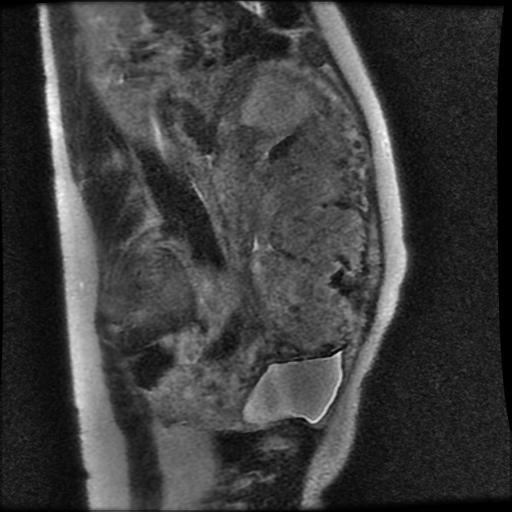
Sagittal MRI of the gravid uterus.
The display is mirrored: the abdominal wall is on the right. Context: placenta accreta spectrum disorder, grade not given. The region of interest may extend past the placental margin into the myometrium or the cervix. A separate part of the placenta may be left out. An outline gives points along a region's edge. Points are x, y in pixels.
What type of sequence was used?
Single-shot TSE.
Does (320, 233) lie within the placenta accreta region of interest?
Yes, it lies within the region.
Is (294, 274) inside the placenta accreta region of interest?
Yes.
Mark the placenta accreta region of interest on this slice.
Placenta accreta region of interest: outline 331,107 309,117 263,187 250,290 262,347 272,362 344,345 369,310 367,172 348,111.